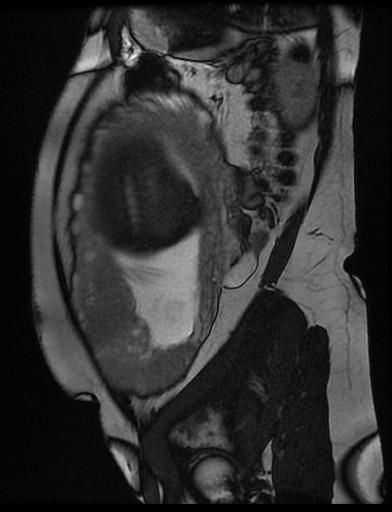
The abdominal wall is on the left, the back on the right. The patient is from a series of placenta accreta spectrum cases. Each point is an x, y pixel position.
MRI of the pelvis in pregnancy, sagittal plane, BTFE (balanced gradient echo).
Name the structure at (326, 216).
Subcutaneous fat.
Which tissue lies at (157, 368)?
Placenta.
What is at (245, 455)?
Hip bone.
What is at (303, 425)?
Gluteal muscle.
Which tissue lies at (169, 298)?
Amniotic fluid.